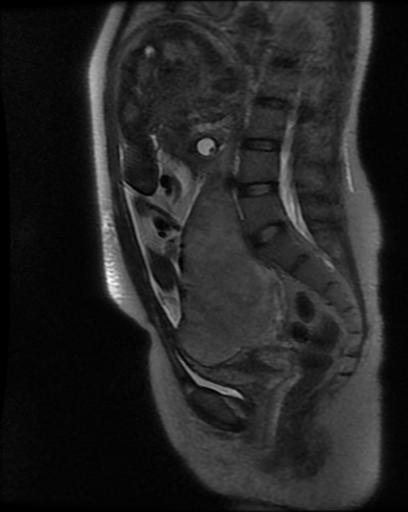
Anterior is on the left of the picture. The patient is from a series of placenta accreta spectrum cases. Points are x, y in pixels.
MRI of the pelvis in pregnancy, sagittal plane, single-shot TSE.
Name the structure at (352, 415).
Subcutaneous fat.
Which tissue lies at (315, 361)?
Rectum or sigmoid colon.
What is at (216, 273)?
Placenta.
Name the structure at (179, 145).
Fetal trunk.
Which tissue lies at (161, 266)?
Fetal limb.